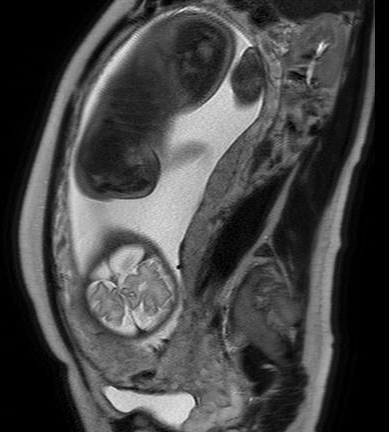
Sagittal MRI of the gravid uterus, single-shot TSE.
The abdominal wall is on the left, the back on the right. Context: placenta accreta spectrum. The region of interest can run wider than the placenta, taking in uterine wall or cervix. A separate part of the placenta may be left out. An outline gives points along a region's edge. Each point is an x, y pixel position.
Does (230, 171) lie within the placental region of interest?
Yes, it lies within the region.
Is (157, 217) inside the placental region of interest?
No, it is outside.
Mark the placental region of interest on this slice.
Placental region of interest: outline 258,125 264,125 265,130 226,220 209,243 196,285 198,303 209,315 210,337 223,360 223,375 211,384 154,392 110,384 75,341 65,312 59,284 66,251 68,248 84,312 92,326 143,353 162,354 181,325 186,285 180,260 211,173 227,148 245,130.